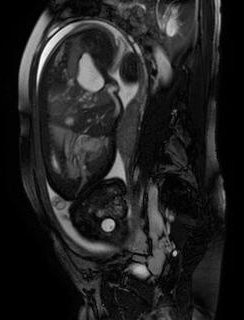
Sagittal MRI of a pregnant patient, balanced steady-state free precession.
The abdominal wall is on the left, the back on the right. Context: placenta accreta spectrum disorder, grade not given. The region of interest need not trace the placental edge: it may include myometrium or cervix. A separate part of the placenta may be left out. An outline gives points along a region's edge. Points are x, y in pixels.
{"placenta accreta region of interest": "outline 136,97 145,98 145,103 133,156 131,161 127,162 116,144 117,132 125,111"}
The region takes up about 1% of the picture's area.